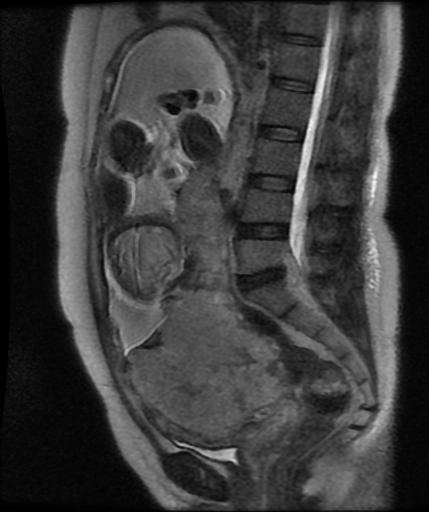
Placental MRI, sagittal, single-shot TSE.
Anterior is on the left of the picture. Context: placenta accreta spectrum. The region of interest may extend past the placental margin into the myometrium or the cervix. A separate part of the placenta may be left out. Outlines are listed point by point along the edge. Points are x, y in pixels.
The region of interest for placenta accreta takes up about 11% of the picture's area.
Position of the region of interest for placenta accreta: outline 213,165 232,241 235,303 273,347 281,372 303,389 300,417 267,451 174,438 124,378 125,355 162,320 190,272 183,205 188,188.